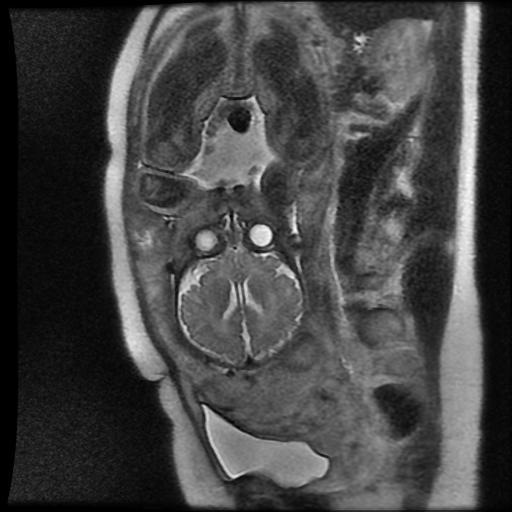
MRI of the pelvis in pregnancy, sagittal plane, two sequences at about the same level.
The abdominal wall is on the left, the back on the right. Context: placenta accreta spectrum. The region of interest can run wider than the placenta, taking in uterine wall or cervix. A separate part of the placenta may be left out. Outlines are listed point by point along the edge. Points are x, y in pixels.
Image 1, single-shot fast spin echo: placenta accreta region of interest, outline 329,144 328,285 330,339 337,364 333,396 317,431 301,438 264,437 227,422 209,407 168,353 136,282 128,236 128,194 129,190 152,205 171,231 169,270 176,328 200,356 224,372 264,373 304,343 308,313 299,190 302,172.
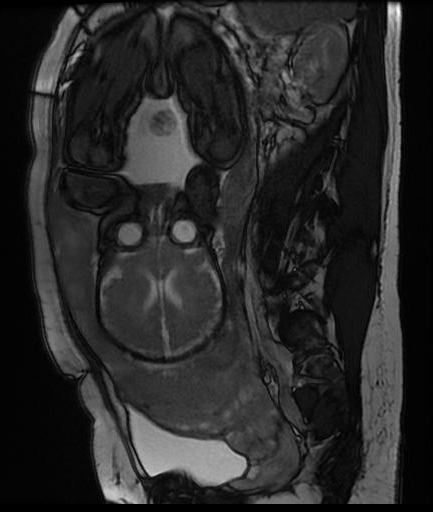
Image 2, balanced steady-state free precession: region of interest, outline 236,167 250,171 234,250 261,390 255,408 236,427 220,434 179,434 140,411 114,386 96,350 69,316 57,277 55,201 83,216 88,233 89,289 98,329 119,355 131,361 148,369 175,367 211,350 228,315 226,223.